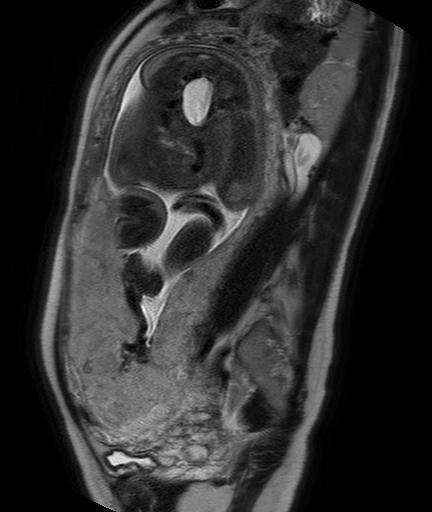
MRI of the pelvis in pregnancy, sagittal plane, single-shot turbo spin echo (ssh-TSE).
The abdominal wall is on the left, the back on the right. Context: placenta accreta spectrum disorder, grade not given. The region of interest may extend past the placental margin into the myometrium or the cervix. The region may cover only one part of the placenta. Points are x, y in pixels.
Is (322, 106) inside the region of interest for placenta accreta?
No, it lies outside the region.
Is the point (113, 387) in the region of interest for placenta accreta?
Yes.